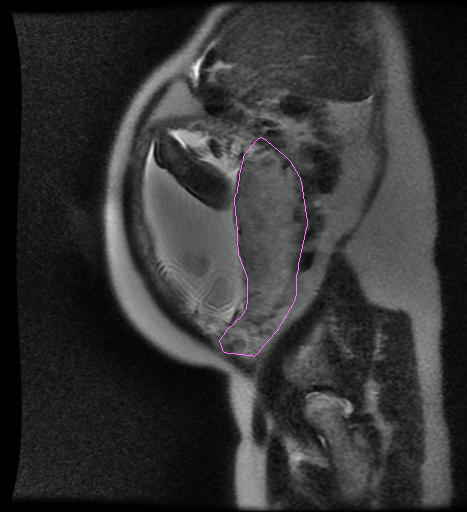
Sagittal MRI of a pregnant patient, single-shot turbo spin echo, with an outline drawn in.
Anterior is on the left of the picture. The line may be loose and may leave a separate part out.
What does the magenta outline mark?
The region of interest for placenta accreta. From top to bottom the region covers roughly 40% of the picture. It fills about 5% of the picture.